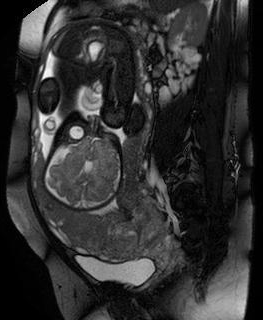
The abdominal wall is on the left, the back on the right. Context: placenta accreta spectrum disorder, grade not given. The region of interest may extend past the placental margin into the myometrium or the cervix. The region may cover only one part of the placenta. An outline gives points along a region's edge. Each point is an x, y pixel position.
Sagittal MRI of the gravid uterus, BTFE (balanced gradient echo).
The placental region of interest spans about 40% of the picture's height. It takes up about 9% of the picture's area.
{"placental region of interest": "outline 126,138 143,138 147,141 138,163 138,172 154,206 170,229 147,257 108,262 62,244 49,228 36,204 32,181 33,150 36,149 41,155 43,189 55,202 77,214 103,218 116,215 119,210 117,198 125,176"}